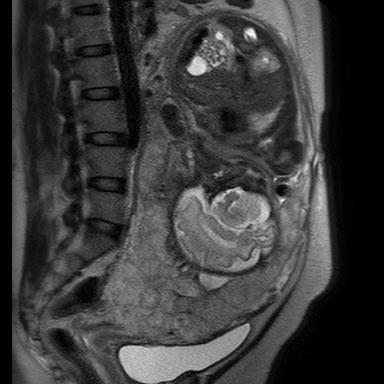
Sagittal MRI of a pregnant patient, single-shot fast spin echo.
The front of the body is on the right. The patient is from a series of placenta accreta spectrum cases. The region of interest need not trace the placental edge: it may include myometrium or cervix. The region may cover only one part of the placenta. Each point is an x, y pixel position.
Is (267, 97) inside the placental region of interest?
No, it is outside.
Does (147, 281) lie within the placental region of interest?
Yes.
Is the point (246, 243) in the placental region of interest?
No, it is outside.